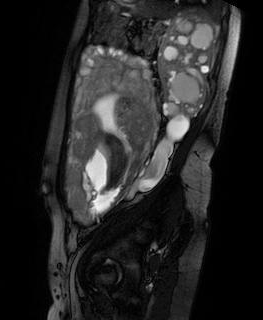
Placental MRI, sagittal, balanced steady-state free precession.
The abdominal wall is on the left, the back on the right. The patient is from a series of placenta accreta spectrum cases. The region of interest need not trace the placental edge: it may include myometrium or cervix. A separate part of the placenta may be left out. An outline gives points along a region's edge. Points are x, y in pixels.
{"placental region of interest": "outline 122,95 132,95 150,103 157,127 147,157 126,189 113,202 127,178 134,156 132,144 113,119 113,106"}
The region is at most about 35% as thick as it is long.